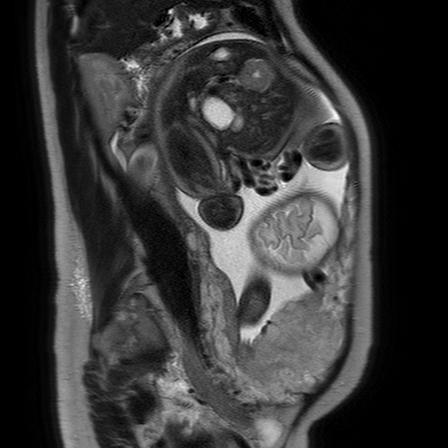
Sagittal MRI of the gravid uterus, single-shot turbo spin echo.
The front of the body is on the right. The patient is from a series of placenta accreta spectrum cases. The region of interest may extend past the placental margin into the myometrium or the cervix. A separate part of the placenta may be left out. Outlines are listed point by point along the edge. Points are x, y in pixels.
Measurements: From top to bottom the placental region of interest covers roughly 35% of the picture. It fills about 6% of the picture.
Placental region of interest: outline (199, 259) (193, 270) (197, 319) (205, 360) (223, 388) (244, 402) (273, 405) (296, 401) (318, 385) (337, 359) (344, 318) (312, 296) (275, 313) (242, 356) (234, 351) (231, 284).